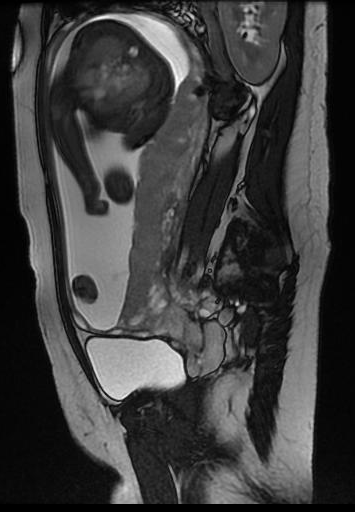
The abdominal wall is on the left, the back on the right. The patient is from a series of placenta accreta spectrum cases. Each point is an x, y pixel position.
Sagittal MRI of a pregnant patient, balanced turbo field echo.
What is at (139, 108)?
Fetal trunk.
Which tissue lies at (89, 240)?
Amniotic fluid.
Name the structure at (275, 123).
Paraspinal muscle.
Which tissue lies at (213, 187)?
Iliopsoas muscle.
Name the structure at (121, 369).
Maternal bladder.